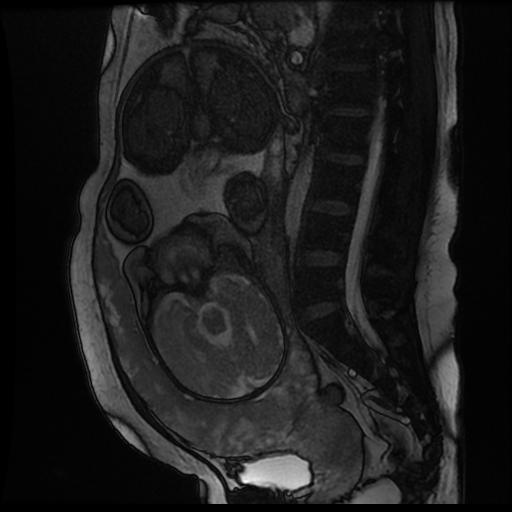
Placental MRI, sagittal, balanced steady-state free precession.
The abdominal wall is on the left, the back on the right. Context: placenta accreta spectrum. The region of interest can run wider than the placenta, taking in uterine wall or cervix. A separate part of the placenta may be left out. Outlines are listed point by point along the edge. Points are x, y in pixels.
{"region of interest for placenta accreta": "outline (281, 209) (288, 303) (308, 353) (315, 389) (351, 418) (357, 432) (357, 463) (346, 469) (330, 471) (314, 466) (294, 451) (244, 459) (212, 454) (188, 444) (124, 376) (101, 305) (96, 244) (103, 231) (125, 276) (132, 314) (168, 381) (191, 399) (206, 404) (257, 401) (280, 385) (290, 364) (290, 324) (272, 277) (269, 254) (271, 226)"}
The region takes up about 7% of the picture's area.